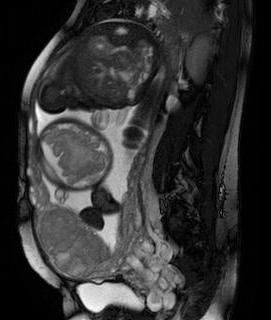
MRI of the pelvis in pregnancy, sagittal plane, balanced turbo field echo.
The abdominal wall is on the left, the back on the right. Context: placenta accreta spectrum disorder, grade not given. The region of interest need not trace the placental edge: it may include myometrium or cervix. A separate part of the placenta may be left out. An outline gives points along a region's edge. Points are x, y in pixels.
Placenta accreta region of interest: outline 56,208 71,212 105,243 110,255 107,272 82,278 55,268 38,240 35,226 39,215.
- The region spans about 20% of the picture's height.